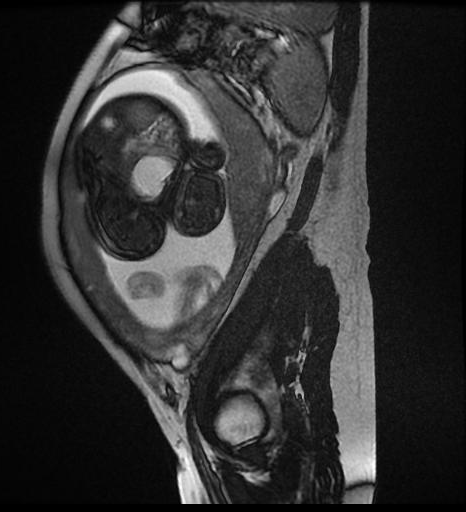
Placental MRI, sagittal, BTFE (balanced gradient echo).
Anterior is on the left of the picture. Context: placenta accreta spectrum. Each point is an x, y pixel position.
Position of the amniotic fluid: (165, 84) and (180, 252).
Position of the fetal trunk: (164, 143).
Position of the subcutaneous fat: (350, 155), (333, 240), (356, 319) and (348, 380).
Position of the placenta: (246, 167).
Position of the gluteal muscle: (298, 444).